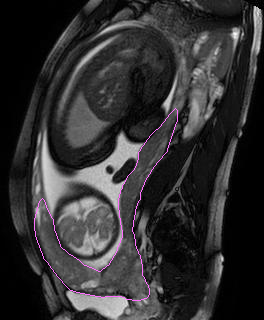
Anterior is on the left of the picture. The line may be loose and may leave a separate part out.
MRI of the pelvis in pregnancy, sagittal plane, balanced SSFP, with an outline drawn in.
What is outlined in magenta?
The placental region of interest. It spans about 60% of the picture's height. It fills about 7% of the picture.